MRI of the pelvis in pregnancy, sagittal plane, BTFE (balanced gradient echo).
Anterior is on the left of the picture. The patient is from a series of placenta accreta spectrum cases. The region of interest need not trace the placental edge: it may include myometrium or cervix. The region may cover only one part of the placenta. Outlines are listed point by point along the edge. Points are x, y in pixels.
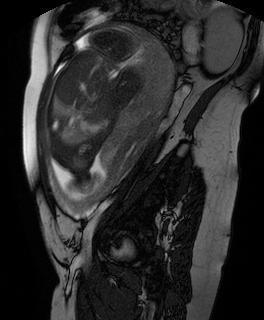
{"placental region of interest": "outline 139,28 158,37 168,51 175,65 176,84 146,147 111,190 101,157 116,125 145,84 142,38 132,29"}
From top to bottom the region covers roughly 50% of the picture. At its thickest the region measures about 20% of its long extent.